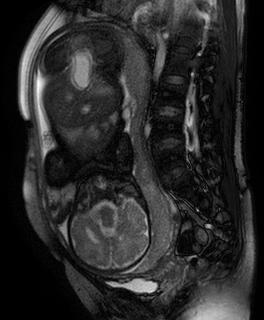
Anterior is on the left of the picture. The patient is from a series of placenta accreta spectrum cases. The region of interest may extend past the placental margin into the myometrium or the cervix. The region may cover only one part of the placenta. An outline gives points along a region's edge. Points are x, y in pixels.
Placental MRI, sagittal, BTFE (balanced gradient echo).
- At its thickest the placenta accreta region of interest measures about 15% of its long extent.
- From top to bottom the region covers roughly 80% of the picture.
Placenta accreta region of interest: outline 118,23 142,45 150,62 150,89 143,135 161,184 172,196 181,215 174,249 175,255 185,261 187,269 179,286 131,274 151,249 153,219 135,174 135,151 130,129 138,110 138,96 131,93 129,88 128,54.